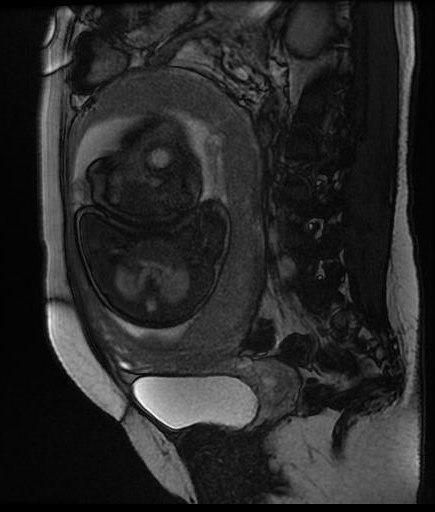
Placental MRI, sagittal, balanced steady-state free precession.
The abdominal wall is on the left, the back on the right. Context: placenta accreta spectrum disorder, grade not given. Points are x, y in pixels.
Paraspinal muscle: (363, 147).
Maternal bladder: (223, 402).
Pubic bone: (229, 455).
Subcutaneous fat: (368, 464).